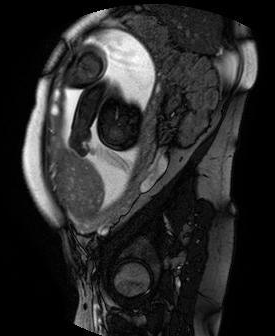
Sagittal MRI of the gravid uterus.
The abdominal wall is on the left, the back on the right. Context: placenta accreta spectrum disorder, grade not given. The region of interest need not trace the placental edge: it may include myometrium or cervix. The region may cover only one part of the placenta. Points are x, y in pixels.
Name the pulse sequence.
BTFE (balanced gradient echo).
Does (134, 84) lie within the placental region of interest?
No, it is outside.
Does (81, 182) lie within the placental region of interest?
Yes, it is inside.